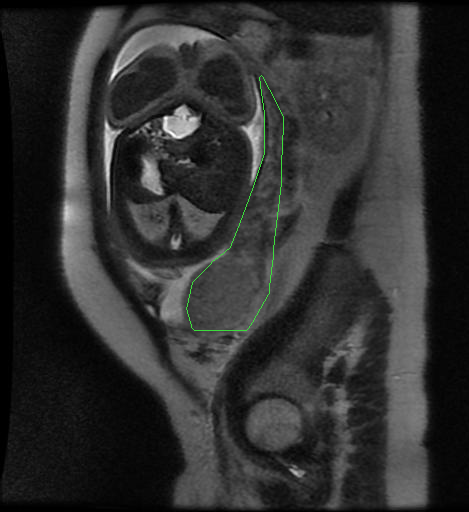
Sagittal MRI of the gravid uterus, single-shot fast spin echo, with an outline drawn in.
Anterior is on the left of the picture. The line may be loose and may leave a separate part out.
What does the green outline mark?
The placental region of interest. It takes up about 4% of the picture's area.